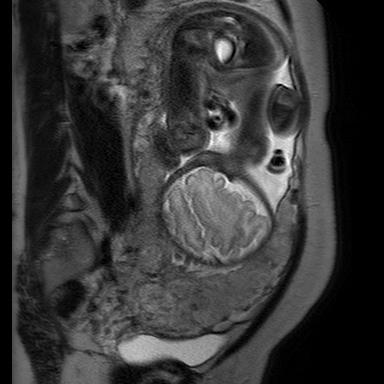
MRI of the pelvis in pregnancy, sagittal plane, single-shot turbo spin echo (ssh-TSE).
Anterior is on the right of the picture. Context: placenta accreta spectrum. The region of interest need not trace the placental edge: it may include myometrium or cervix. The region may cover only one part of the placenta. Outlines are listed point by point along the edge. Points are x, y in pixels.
Position of the region of interest for placenta accreta: outline (131, 138) (139, 209) (114, 238) (115, 271) (103, 288) (110, 320) (123, 332) (178, 337) (216, 332) (256, 310) (289, 261) (294, 211) (288, 188) (277, 208) (277, 231) (246, 265) (216, 277) (182, 272) (173, 266) (155, 225) (161, 169) (142, 142).
- The region takes up about 10% of the picture's area.
- From top to bottom the region covers roughly 50% of the picture.